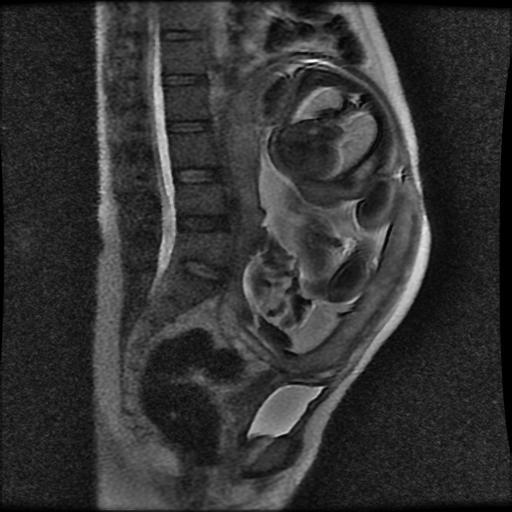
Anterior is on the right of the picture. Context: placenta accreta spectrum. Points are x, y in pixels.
Sagittal MRI of a pregnant patient, single-shot fast spin echo.
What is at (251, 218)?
Myometrium.
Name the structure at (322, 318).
Amniotic fluid.
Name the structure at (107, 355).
Subcutaneous fat.